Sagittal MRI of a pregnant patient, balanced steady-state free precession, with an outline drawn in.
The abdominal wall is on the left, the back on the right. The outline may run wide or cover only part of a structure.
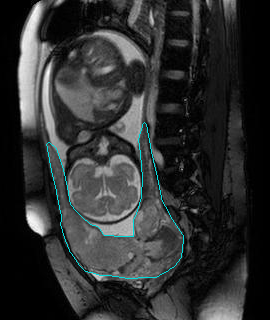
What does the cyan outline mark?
The placental region of interest. From top to bottom the region covers roughly 50% of the picture. It takes up about 8% of the picture's area.